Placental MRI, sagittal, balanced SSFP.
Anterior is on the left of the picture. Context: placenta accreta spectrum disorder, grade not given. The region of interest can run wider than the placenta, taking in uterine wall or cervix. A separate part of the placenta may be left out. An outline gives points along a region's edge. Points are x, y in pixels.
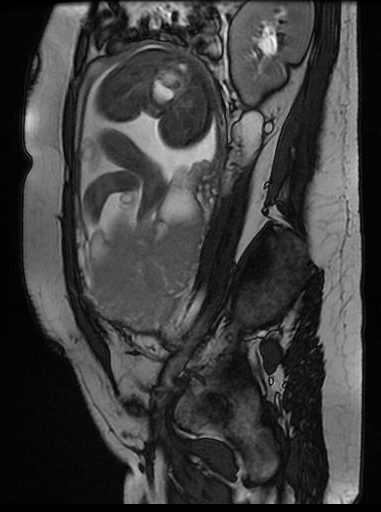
Measurements: The placental region of interest takes up about 7% of the picture's area. At its thickest the region measures about 50% of its long extent.
Placental region of interest: outline 207,157 223,161 220,181 178,323 169,332 138,332 102,317 81,291 81,227 87,238 95,229 109,237 122,218 135,232 155,219 180,168 188,171.